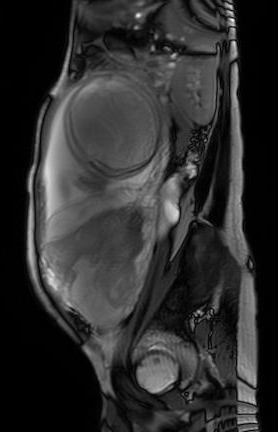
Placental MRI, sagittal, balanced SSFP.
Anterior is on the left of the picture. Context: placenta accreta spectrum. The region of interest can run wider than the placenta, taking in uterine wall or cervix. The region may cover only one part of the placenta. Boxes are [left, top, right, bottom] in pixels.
Region of interest for placenta accreta: box [39, 189, 158, 330].
- At its thickest the region measures about 75% of its long extent.
- It takes up about 10% of the picture's area.